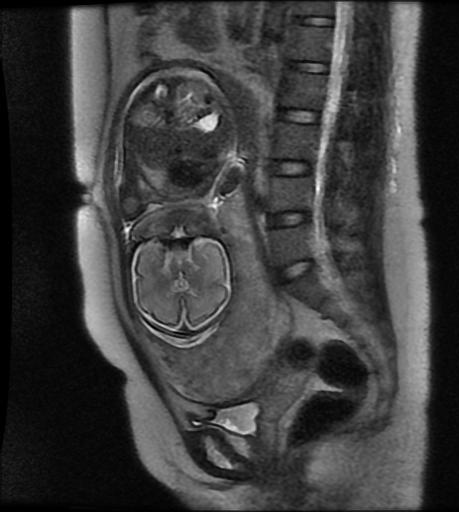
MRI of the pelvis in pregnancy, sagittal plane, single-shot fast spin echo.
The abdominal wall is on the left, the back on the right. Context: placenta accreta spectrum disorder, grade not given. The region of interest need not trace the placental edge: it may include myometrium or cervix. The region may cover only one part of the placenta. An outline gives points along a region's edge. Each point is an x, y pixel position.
Placental region of interest: outline 248,183 259,243 271,279 286,297 290,330 270,370 250,393 221,404 200,403 170,388 153,366 132,320 142,322 157,339 180,350 196,348 214,336 235,301 238,275 220,211 226,200.
At its thickest the region measures about 30% of its long extent. It fills about 6% of the picture.